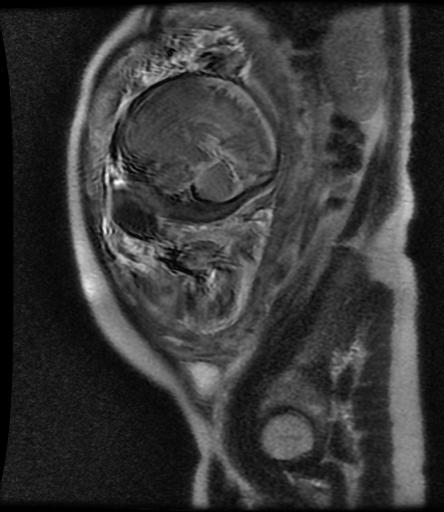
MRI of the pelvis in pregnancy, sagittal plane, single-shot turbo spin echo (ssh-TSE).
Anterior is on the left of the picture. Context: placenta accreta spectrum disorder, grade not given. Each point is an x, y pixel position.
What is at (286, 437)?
Femoral head.
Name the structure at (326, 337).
Hip bone.
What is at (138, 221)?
Fetal limb.
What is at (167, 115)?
Fetal brain.
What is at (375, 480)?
Gluteal muscle.